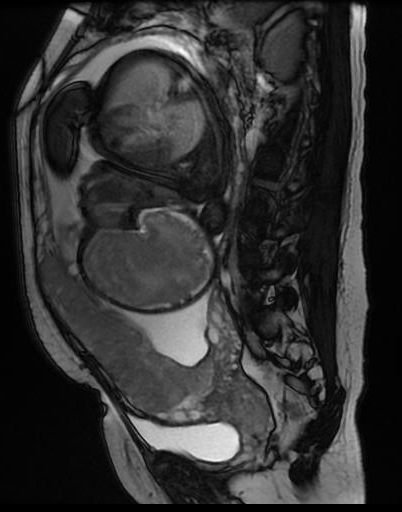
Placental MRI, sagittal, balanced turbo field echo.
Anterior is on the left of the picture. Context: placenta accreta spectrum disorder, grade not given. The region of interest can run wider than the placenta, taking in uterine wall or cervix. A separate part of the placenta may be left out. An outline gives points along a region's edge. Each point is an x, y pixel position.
The placental region of interest takes up about 8% of the picture's area.
Position of the placental region of interest: outline (48, 249) (100, 312) (119, 315) (154, 350) (189, 368) (210, 350) (207, 309) (219, 290) (242, 344) (240, 365) (263, 390) (275, 428) (250, 442) (229, 421) (168, 423) (135, 407) (49, 301) (41, 275).